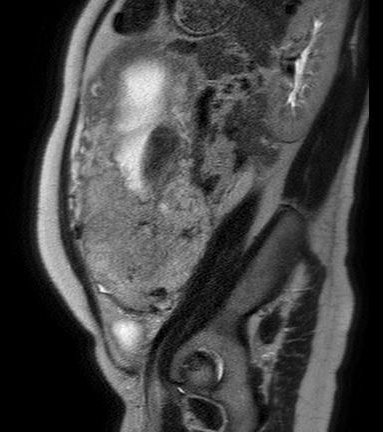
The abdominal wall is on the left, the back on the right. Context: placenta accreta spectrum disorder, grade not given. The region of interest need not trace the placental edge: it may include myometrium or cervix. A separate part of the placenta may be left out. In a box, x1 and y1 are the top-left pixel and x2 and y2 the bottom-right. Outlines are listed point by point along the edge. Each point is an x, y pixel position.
MRI of the pelvis in pregnancy, sagittal plane, single-shot fast spin echo, slices from one side toward the other.
Image 1: placenta accreta region of interest, box x1=69 y1=152 x2=212 y2=314.
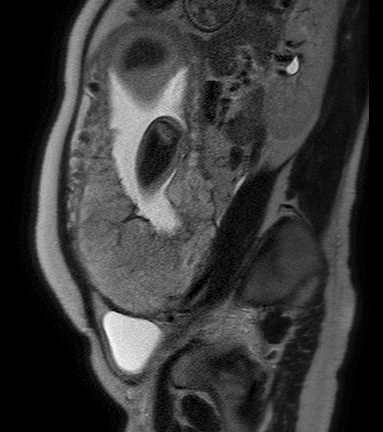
Image 2: region of interest, outline 105,143 132,217 148,224 158,238 177,237 201,225 211,225 214,232 210,256 162,315 133,314 106,302 68,246 63,203 67,177.
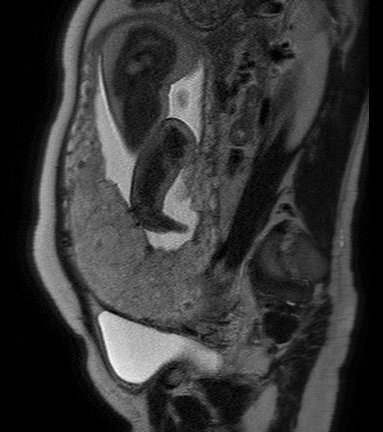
Image 3: region of interest, outline 93,134 105,181 154,251 170,258 192,245 203,210 216,219 219,238 205,274 206,308 192,325 146,323 112,311 83,286 62,243 65,183.
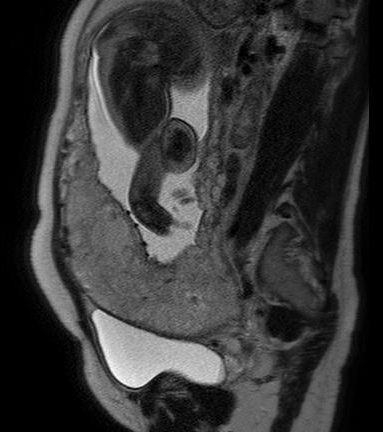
Image 4: region of interest, outline 84,143 98,183 132,221 142,253 153,264 171,267 194,248 208,209 214,211 221,247 237,282 240,305 234,323 201,337 168,335 112,316 84,292 59,261 57,211 62,168.
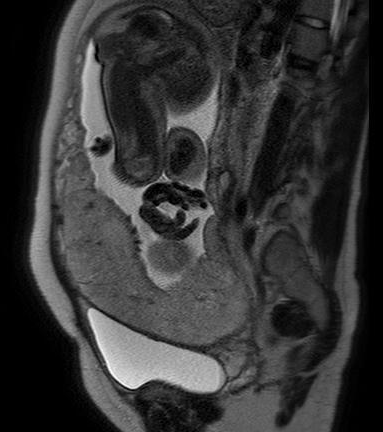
Image 5: region of interest, outline 79,149 92,187 133,231 146,276 158,291 179,284 205,255 206,227 213,217 249,292 251,318 214,346 193,346 152,337 98,309 65,274 56,235 56,179.
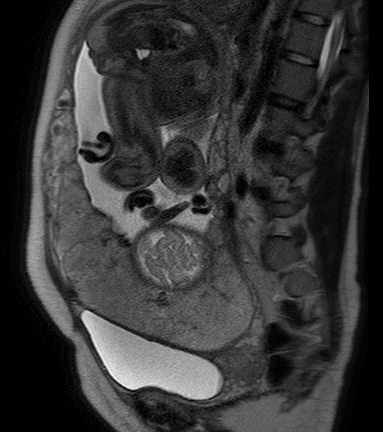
Image 6: region of interest, outline 71,160 90,212 107,221 105,234 124,249 134,278 157,293 180,294 202,286 212,265 208,229 221,206 230,245 256,297 239,341 219,351 195,352 78,304 60,280 50,249 50,201.
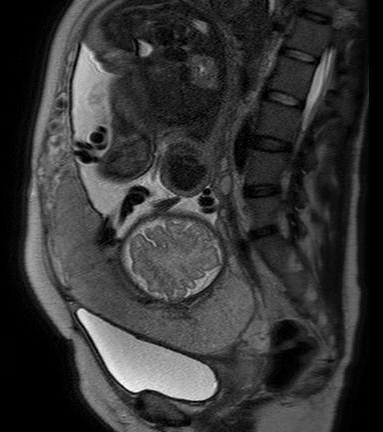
Image 7: region of interest, outline 71,160 100,215 98,245 140,301 186,312 222,284 227,254 221,217 253,288 255,311 244,331 246,344 266,360 245,393 194,356 149,341 68,296 53,267 46,219 53,186.
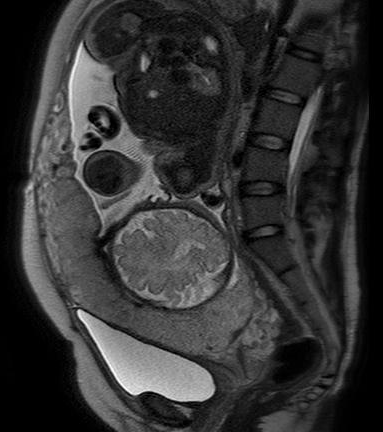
Image 8: region of interest, outline 64,148 72,162 71,176 99,218 92,220 95,258 125,298 155,313 202,311 239,287 238,251 277,321 268,354 256,354 264,368 255,380 223,382 205,364 103,322 58,284 41,201.
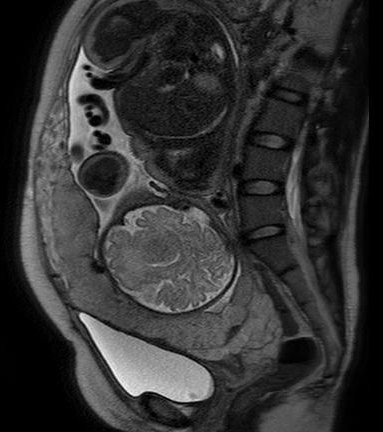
Image 9: region of interest, outline 62,157 96,215 90,264 135,306 163,317 221,314 234,296 245,256 253,280 271,295 281,325 276,354 263,373 242,384 224,383 182,352 114,327 68,302 46,262 33,194 39,167.
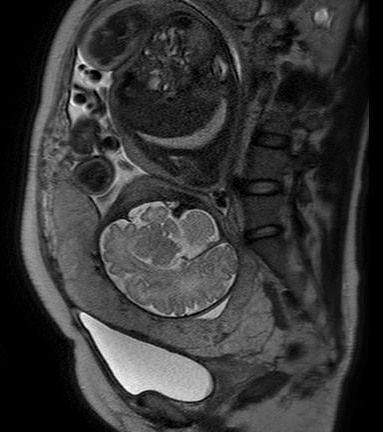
Image 10: region of interest, outline 61,171 98,211 94,243 102,279 121,301 163,321 221,316 235,293 242,264 232,213 272,315 261,348 244,357 199,359 114,327 74,304 62,293 45,249 41,217 44,192.
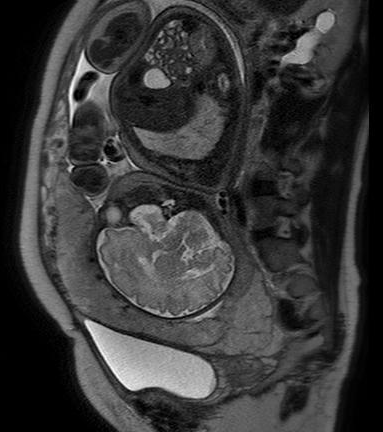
Image 11: region of interest, outline 57,168 93,212 90,259 104,287 119,303 147,317 189,323 221,312 238,274 237,247 227,220 265,282 272,310 269,342 248,356 214,358 116,332 86,317 59,293 44,267 42,185.
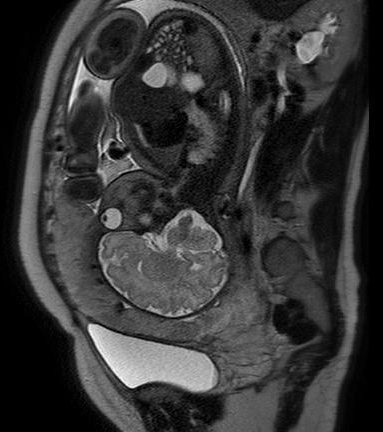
Image 12: region of interest, outline 58,189 93,215 94,231 89,244 92,276 114,297 118,309 182,323 194,322 217,305 230,288 233,233 262,295 260,316 248,332 227,344 210,348 124,334 95,322 59,293 44,260 40,229 49,201.